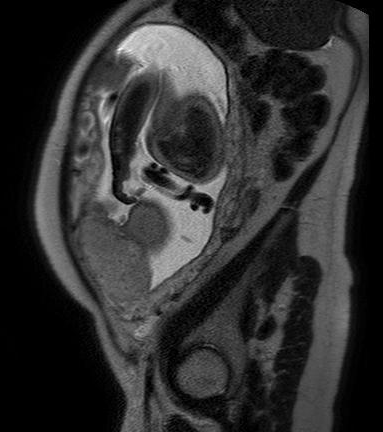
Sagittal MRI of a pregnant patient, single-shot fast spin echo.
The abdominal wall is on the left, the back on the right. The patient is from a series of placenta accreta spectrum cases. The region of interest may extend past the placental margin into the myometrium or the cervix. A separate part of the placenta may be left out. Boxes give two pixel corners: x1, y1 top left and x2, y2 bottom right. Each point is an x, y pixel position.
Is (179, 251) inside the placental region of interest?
No, it is outside.
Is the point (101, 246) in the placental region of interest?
Yes.
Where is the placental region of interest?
Placental region of interest: box x1=73 y1=205 x2=148 y2=311.